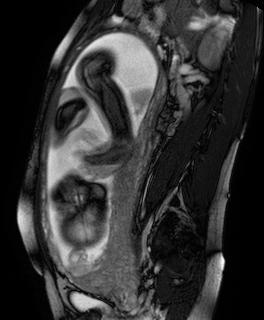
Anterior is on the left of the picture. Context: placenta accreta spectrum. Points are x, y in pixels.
Sagittal MRI of the gravid uterus, BTFE (balanced gradient echo).
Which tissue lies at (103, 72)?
Fetal limb.
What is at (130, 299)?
Myometrium.
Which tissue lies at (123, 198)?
Placenta.
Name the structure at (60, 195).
Fetal brain.
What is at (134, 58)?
Amniotic fluid.